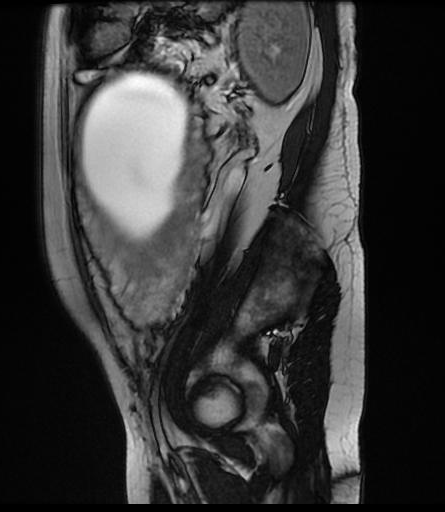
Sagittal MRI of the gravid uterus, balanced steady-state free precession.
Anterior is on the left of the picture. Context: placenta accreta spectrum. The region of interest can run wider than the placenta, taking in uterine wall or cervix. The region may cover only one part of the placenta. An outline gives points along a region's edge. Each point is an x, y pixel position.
The region of interest for placenta accreta takes up about 5% of the picture's area.
Region of interest for placenta accreta: outline 202,139 208,147 197,237 179,309 144,326 132,323 115,303 83,229 77,169 113,227 128,240 148,240 168,214 186,154.